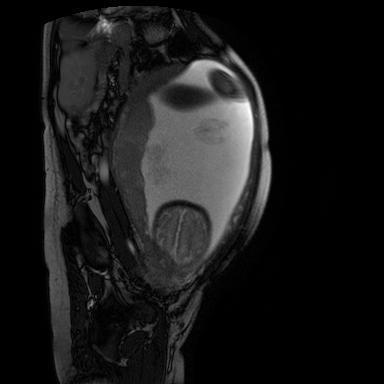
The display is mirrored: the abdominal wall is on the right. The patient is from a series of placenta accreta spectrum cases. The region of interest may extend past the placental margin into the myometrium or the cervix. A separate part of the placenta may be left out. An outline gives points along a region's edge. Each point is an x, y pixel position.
Placental MRI, sagittal.
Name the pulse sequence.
Balanced SSFP.
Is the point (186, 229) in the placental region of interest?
No.
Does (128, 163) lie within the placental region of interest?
Yes, it lies within the region.
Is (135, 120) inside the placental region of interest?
Yes.
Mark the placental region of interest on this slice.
Placental region of interest: outline 141,93 129,100 109,149 115,186 131,219 141,271 162,288 176,288 198,272 207,254 181,263 164,255 146,236 139,157 151,125.